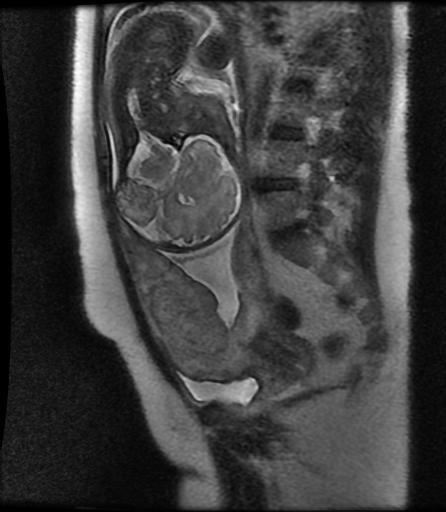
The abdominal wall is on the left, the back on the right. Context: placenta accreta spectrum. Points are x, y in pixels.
Placental MRI, sagittal, single-shot fast spin echo.
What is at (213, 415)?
Pubic bone.
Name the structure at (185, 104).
Fetal trunk.
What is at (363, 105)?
Paraspinal muscle.
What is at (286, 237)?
Maternal vertebral body.